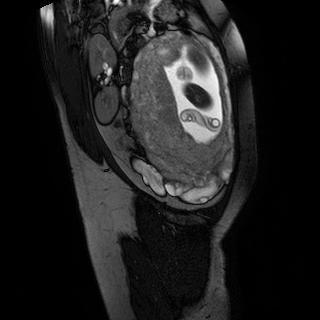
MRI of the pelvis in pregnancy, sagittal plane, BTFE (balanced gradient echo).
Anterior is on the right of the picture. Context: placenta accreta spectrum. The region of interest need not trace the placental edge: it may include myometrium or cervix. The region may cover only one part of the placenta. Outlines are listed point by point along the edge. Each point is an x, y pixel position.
The placental region of interest fills about 7% of the picture.
Position of the placental region of interest: outline 178,30 150,38 134,61 132,127 161,175 170,182 195,186 216,172 223,157 224,131 210,145 203,145 196,144 181,128 161,69 173,61 189,38.